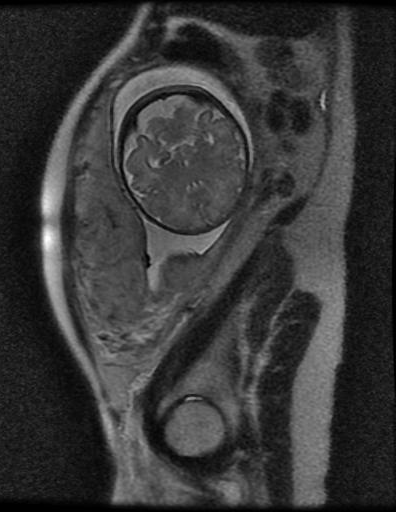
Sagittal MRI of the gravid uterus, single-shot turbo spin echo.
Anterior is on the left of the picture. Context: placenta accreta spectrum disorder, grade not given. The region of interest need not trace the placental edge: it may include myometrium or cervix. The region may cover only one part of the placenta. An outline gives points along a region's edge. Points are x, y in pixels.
The region of interest for placenta accreta fills about 8% of the picture. From top to bottom the region covers roughly 55% of the picture.
Region of interest for placenta accreta: outline (114, 87) (105, 105) (106, 145) (111, 171) (142, 229) (145, 290) (159, 292) (175, 256) (206, 252) (174, 321) (151, 349) (126, 363) (99, 356) (84, 332) (72, 269) (78, 148).